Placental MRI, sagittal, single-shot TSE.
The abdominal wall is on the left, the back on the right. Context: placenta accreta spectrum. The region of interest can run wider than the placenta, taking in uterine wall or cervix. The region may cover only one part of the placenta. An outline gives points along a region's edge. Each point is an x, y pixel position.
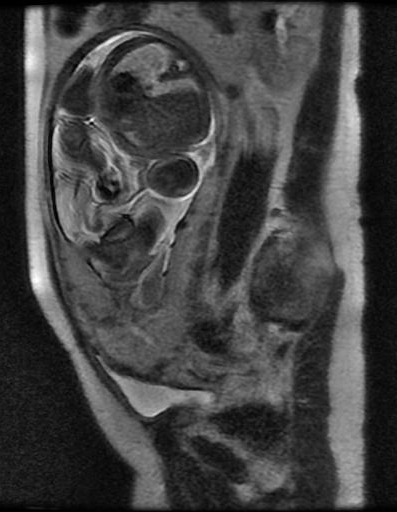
The placenta accreta region of interest takes up about 8% of the picture's area. It spans about 45% of the picture's height.
Placenta accreta region of interest: outline (214, 170) (221, 177) (194, 280) (189, 323) (193, 339) (218, 354) (227, 374) (215, 388) (199, 391) (169, 387) (108, 368) (84, 335) (61, 287) (54, 216) (96, 273) (120, 297) (136, 307) (150, 308) (164, 296) (180, 223).